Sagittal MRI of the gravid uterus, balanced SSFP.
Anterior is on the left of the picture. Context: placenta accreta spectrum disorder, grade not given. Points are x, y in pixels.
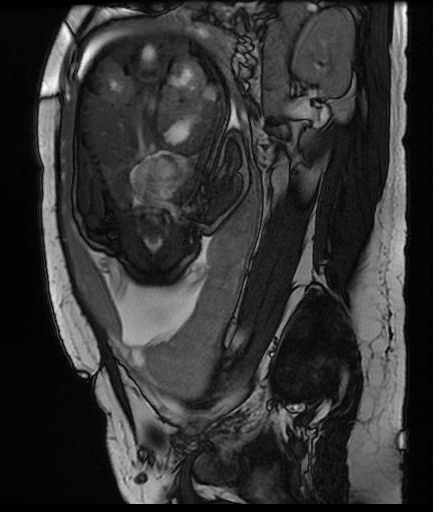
{"maternal kidney": "(335, 60)", "fetal trunk": "(173, 104)", "paraspinal muscle": "(354, 179)", "placenta": "(217, 305)", "subcutaneous fat": "(369, 453)", "gluteal muscle": "(286, 462)"}